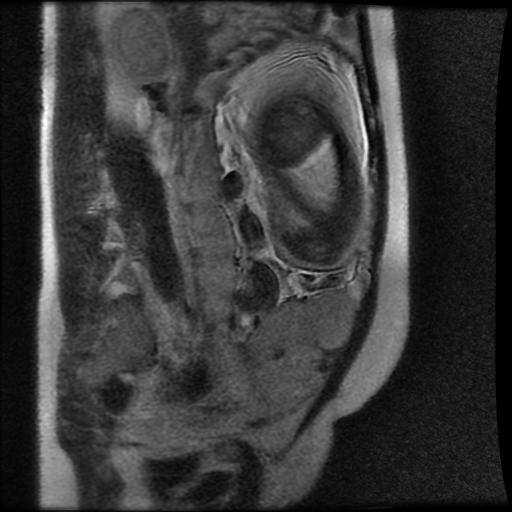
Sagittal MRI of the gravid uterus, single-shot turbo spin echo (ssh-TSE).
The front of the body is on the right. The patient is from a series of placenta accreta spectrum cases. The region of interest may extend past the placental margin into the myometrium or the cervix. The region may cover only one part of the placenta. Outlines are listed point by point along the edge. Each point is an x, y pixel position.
Position of the region of interest for placenta accreta: outline (208, 119) (186, 148) (176, 178) (193, 261) (194, 309) (223, 404) (239, 426) (252, 426) (311, 395) (331, 376) (358, 304) (348, 287) (290, 300) (235, 345) (229, 329) (234, 243).
- At its thickest the region measures about 30% of its long extent.